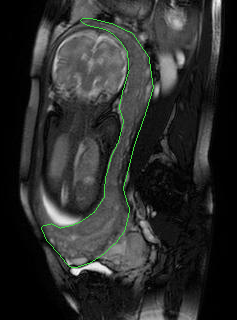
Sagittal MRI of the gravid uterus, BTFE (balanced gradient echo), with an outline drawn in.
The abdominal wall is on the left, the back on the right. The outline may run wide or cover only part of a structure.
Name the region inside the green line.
The placental region of interest. At its thickest the region measures about 15% of its long extent. It takes up about 8% of the picture's area.